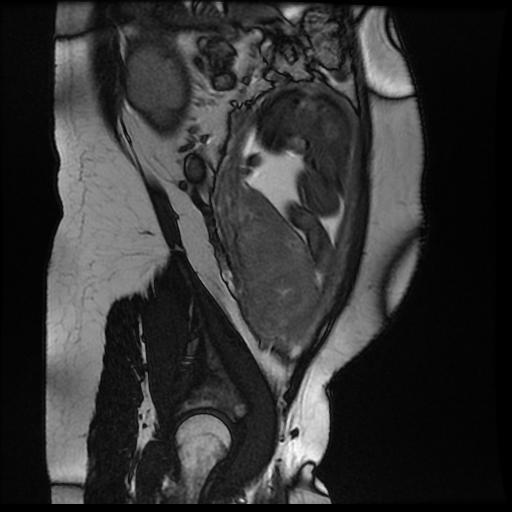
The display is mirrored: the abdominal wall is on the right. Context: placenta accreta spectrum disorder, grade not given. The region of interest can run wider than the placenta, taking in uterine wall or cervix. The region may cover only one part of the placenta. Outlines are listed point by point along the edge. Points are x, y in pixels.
Sagittal MRI of a pregnant patient, balanced turbo field echo.
Placental region of interest: outline 232,175 216,178 211,200 236,295 262,345 290,361 330,311 316,288 307,247 258,192.
Measurements: At its thickest the region measures about 40% of its long extent. From top to bottom the region covers roughly 35% of the picture.